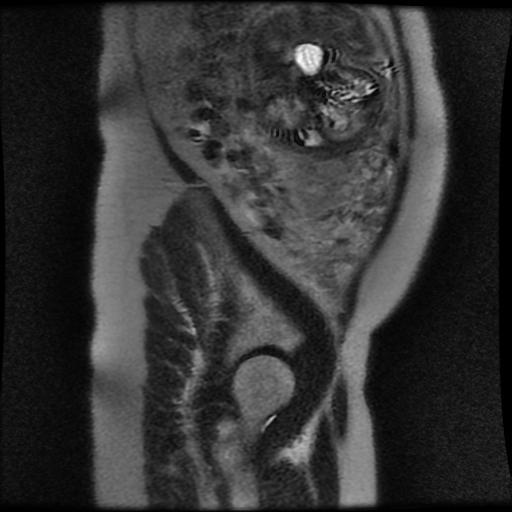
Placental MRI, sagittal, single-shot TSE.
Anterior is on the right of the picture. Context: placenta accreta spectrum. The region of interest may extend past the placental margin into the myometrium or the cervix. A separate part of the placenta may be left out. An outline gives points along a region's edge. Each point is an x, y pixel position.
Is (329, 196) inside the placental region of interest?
Yes.
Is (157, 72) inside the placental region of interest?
No, it is outside.
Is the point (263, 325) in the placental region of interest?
No, it lies outside the region.
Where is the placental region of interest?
Placental region of interest: outline (242, 126) (270, 213) (300, 237) (343, 233) (386, 201) (390, 177) (372, 145) (330, 162) (312, 161) (270, 148).